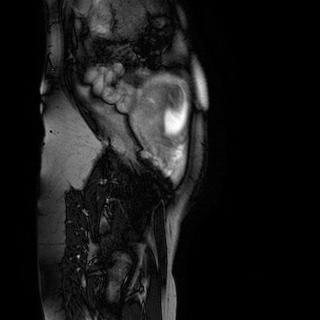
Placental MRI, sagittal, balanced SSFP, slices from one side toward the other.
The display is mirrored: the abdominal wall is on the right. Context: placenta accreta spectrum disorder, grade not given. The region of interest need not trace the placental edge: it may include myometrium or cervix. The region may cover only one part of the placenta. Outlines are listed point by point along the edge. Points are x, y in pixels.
Image 1: region of interest for placenta accreta, outline 169,73 156,73 143,80 135,92 128,120 144,147 140,153 151,157 163,173 171,175 172,183 177,183 184,167 188,123 177,134 166,136 162,132 165,90 171,83 182,81.
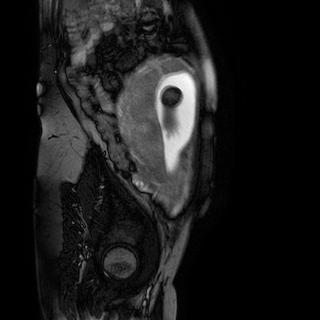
Image 2: region of interest, outline 166,54 151,56 127,80 117,116 137,170 134,172 134,185 139,190 150,192 170,212 176,213 185,199 191,174 191,144 190,142 183,149 178,166 173,176 169,177 164,169 162,140 152,109 152,96 154,86 163,74 182,69 192,72 193,68 182,58.
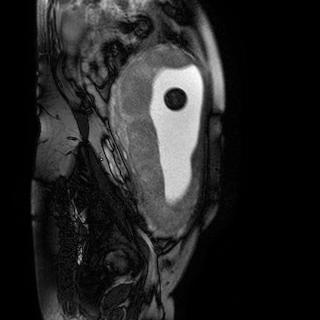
Image 3: region of interest, outline 168,43 149,45 129,58 111,87 108,110 130,191 157,236 177,231 188,219 197,195 193,174 189,188 176,205 164,204 164,182 148,114 149,83 160,66 176,68 195,60 181,46.
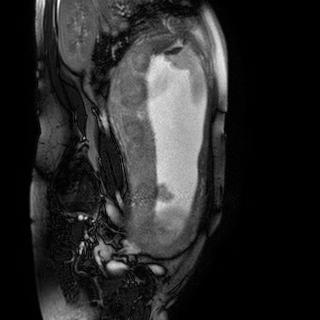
Image 4: region of interest, outline 169,32 157,32 142,37 124,51 112,72 108,97 110,128 121,153 128,181 123,212 124,228 136,244 150,254 162,248 153,236 151,227 155,194 155,148 145,113 143,76 148,57 174,41 174,36.
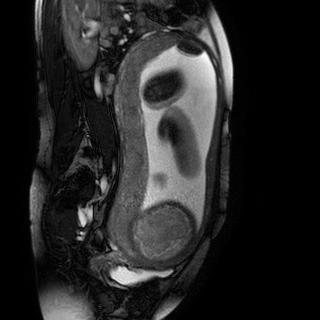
Image 5: region of interest, outline 171,29 147,32 135,40 125,54 114,79 112,106 118,134 119,166 107,218 107,234 112,249 128,264 137,267 153,267 134,253 128,242 130,220 139,205 147,176 137,78 144,63 181,36 178,30.
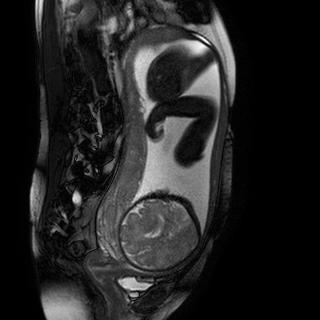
Image 6: region of interest, outline 168,23 151,25 129,36 117,54 114,75 123,107 124,136 118,168 98,204 97,247 85,256 89,276 97,281 106,282 121,276 138,277 123,260 116,238 116,225 138,185 146,148 132,59 135,51 146,44 170,42 182,37 197,39 188,30.
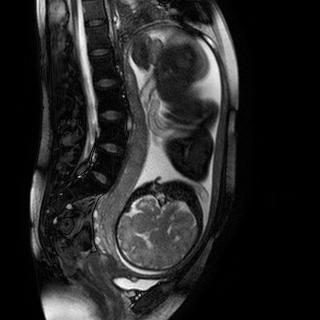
Image 7: region of interest, outline 125,58 128,139 118,175 94,207 91,219 96,251 89,252 85,261 86,273 93,280 105,283 113,277 134,274 118,258 113,232 115,219 141,169 146,146 144,114 130,65.
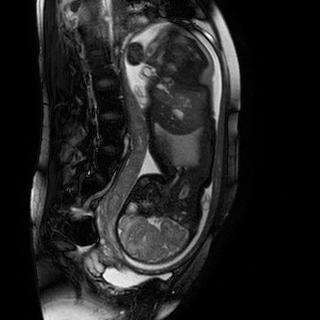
Image 8: region of interest, outline 122,77 129,126 128,152 112,185 96,205 95,214 99,237 98,258 111,266 122,262 112,233 112,219 143,158 147,135 139,106.
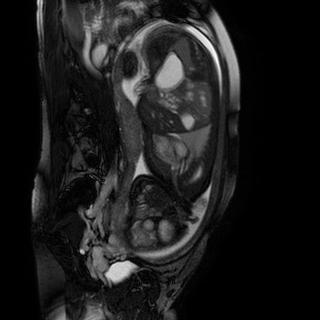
Image 9: region of interest, outline 115,87 115,109 121,136 123,173 111,215 110,242 111,245 116,248 129,251 120,226 123,215 124,198 142,138 138,118 134,109 129,101.